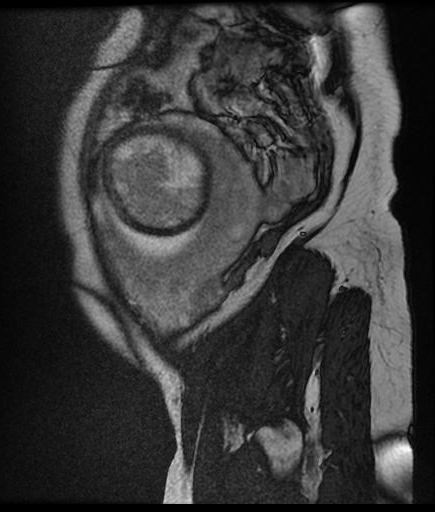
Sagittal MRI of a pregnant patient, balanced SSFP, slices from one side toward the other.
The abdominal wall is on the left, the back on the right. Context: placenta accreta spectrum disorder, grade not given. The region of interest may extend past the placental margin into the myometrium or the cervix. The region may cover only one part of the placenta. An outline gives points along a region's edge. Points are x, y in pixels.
Image 1: placental region of interest, outline 181,110 207,119 230,139 259,190 255,233 223,276 219,302 202,321 173,336 157,334 131,313 95,241 94,207 101,194 121,247 139,261 161,262 189,250 215,196 212,147 190,127 145,120.
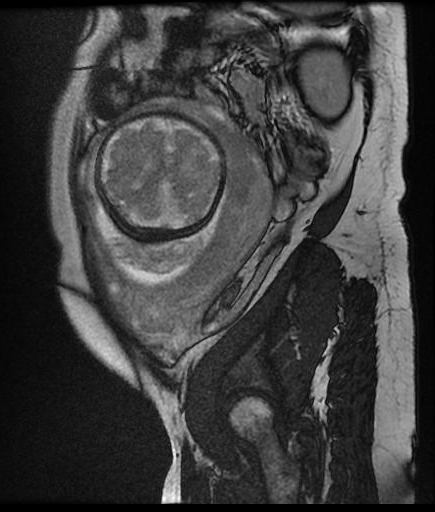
Image 2: region of interest, outline 161,98 195,100 224,110 247,129 272,181 271,216 264,230 202,316 187,347 163,365 142,351 114,317 91,251 94,229 123,281 141,290 162,287 195,266 220,226 229,171 222,138 208,119 164,107 139,110 117,121 137,105.
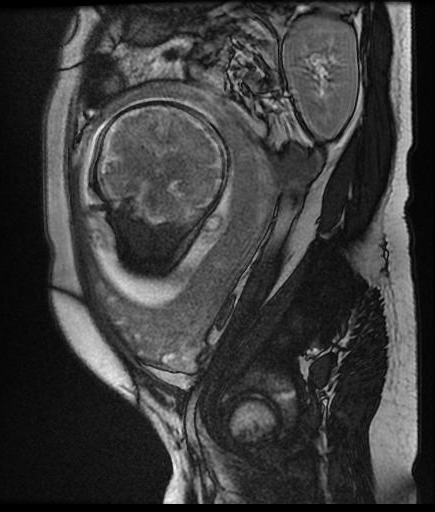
Image 3: region of interest, outline 162,81 204,89 234,111 264,151 279,185 263,237 220,304 197,370 178,372 141,362 111,330 89,294 85,249 85,243 100,279 126,302 160,309 179,297 226,231 231,210 232,149 215,115 180,96 142,94 121,101 103,117 106,107 123,91.
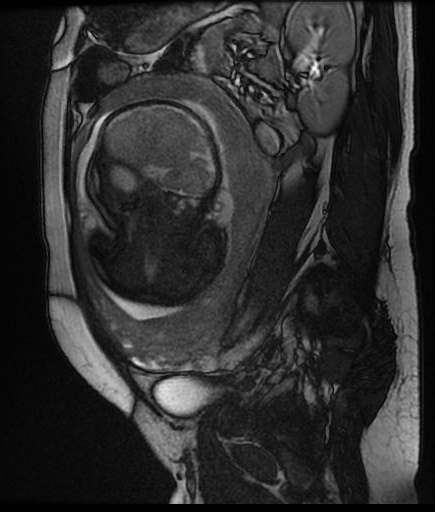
Image 4: region of interest, outline 162,71 199,75 216,84 241,112 271,167 270,207 247,276 232,303 215,369 164,371 136,363 94,310 82,272 81,245 96,283 123,312 139,320 161,319 200,296 221,274 230,256 235,204 225,149 210,108 198,98 162,97 94,117 94,109 112,90 140,74.
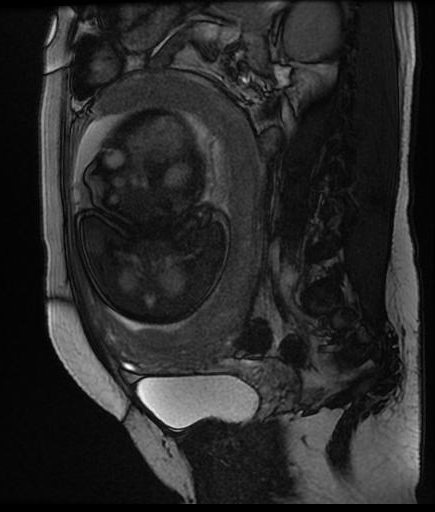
Image 5: region of interest, outline 152,68 188,70 214,83 243,110 256,133 262,158 264,246 251,313 226,359 215,370 198,374 160,371 148,364 137,355 137,331 178,331 190,325 217,296 231,243 229,165 218,134 201,118 169,105 149,103 92,116 84,109 95,91 120,74.
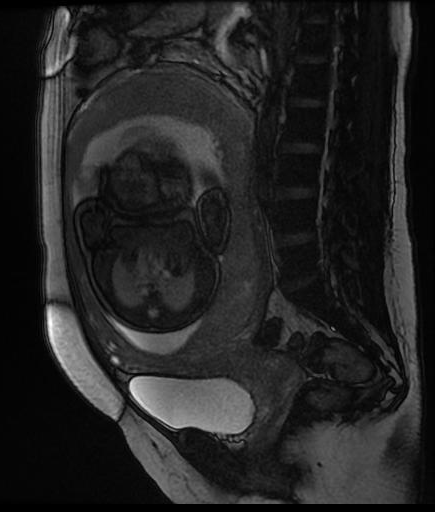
Image 6: region of interest, outline 167,61 196,66 225,85 255,120 255,193 271,283 252,342 264,352 292,357 302,372 284,399 270,400 226,378 159,373 220,296 235,226 222,146 206,125 178,114 129,114 85,148 64,191 67,130 80,103 119,71.
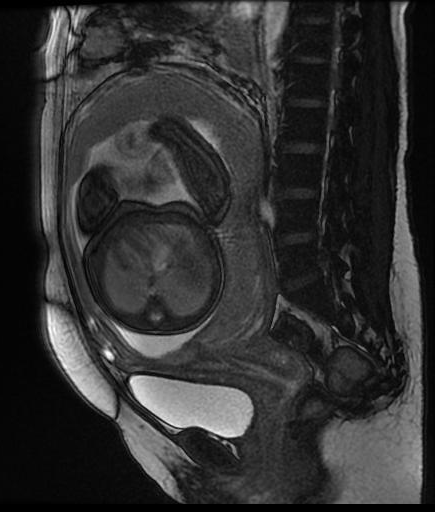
Image 7: region of interest, outline 166,63 220,77 262,125 262,187 257,208 266,224 272,255 274,305 269,335 306,360 311,372 298,390 267,396 155,372 162,357 202,331 225,296 224,243 235,210 234,189 222,143 210,122 191,115 143,119 97,143 66,189 60,178 65,131 79,103 122,70.
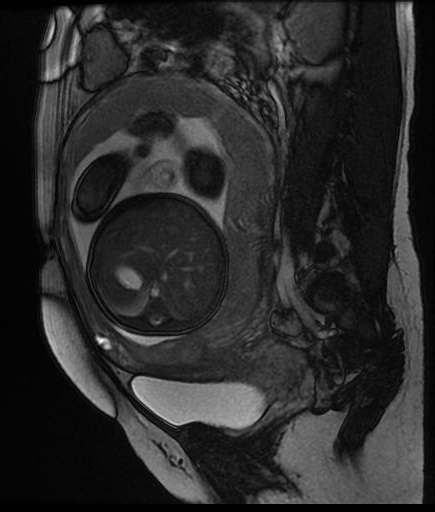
Image 8: region of interest, outline 147,71 192,74 220,87 250,110 272,141 278,203 271,232 271,296 264,320 272,336 306,360 282,391 265,391 242,380 199,381 132,373 106,353 93,329 95,314 127,339 169,343 187,338 217,318 228,289 230,256 223,229 229,177 236,159 209,119 145,109 93,146 75,165 61,166 58,159 68,123 106,83.
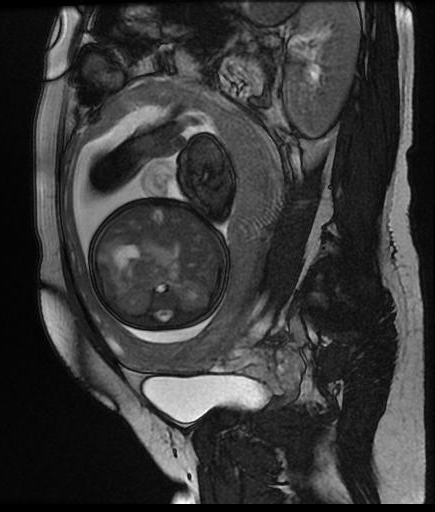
Image 9: region of interest, outline 155,73 194,80 251,112 269,134 283,173 278,224 250,308 215,365 186,375 138,370 122,356 115,326 142,341 172,345 196,338 216,319 230,281 229,235 236,196 237,165 227,144 200,110 140,104 108,130 76,147 104,103 135,79.
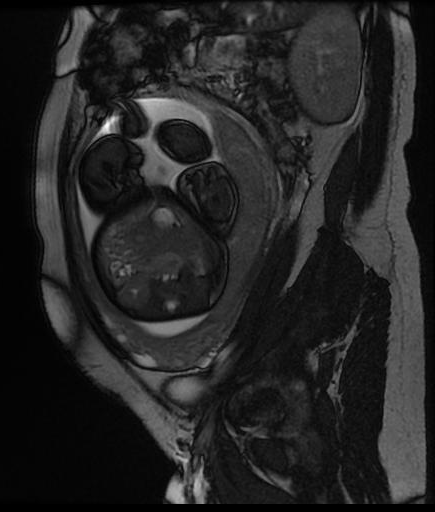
Image 10: region of interest, outline 222,100 265,136 282,191 279,226 237,318 211,362 183,370 142,365 120,347 97,314 81,281 82,256 84,251 95,283 112,308 150,336 170,338 184,333 211,313 228,288 232,242 244,196 217,134 214,113.
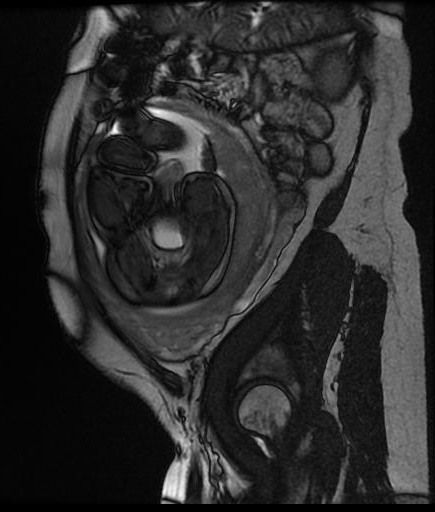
Image 11: region of interest, outline 209,114 242,128 259,155 275,199 274,228 257,271 218,334 203,343 198,353 183,360 166,360 131,339 94,294 83,263 79,229 89,234 100,271 116,300 133,311 180,316 211,301 222,288 234,258 240,212 237,189 213,151.